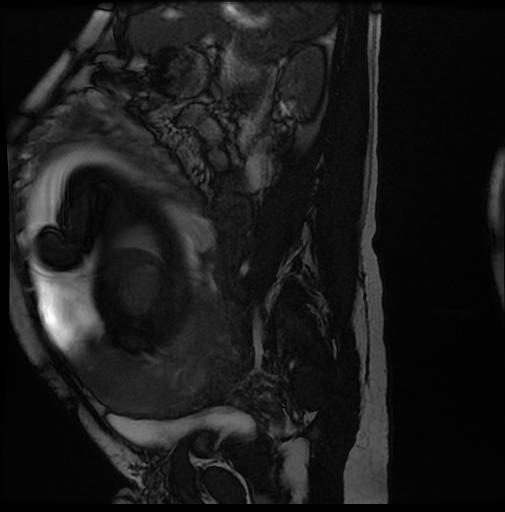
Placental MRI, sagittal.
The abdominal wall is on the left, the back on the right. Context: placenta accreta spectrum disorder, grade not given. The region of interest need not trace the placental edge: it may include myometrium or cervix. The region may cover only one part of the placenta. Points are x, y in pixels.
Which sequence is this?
Balanced SSFP.
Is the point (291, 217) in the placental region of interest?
No, it lies outside the region.
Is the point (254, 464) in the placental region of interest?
No, it is outside.
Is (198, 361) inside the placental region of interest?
Yes, it lies within the region.